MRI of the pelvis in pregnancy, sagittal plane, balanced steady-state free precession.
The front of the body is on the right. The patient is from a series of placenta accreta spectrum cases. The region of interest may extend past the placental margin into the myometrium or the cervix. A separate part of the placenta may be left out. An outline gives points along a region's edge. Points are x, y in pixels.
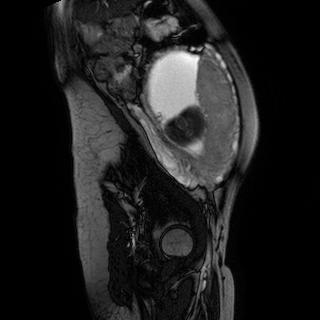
- From top to bottom the placenta accreta region of interest covers roughly 40% of the picture.
Placenta accreta region of interest: outline 214,58 201,59 199,71 198,90 207,111 204,149 193,156 168,144 171,171 190,187 215,184 237,149 239,111 232,77.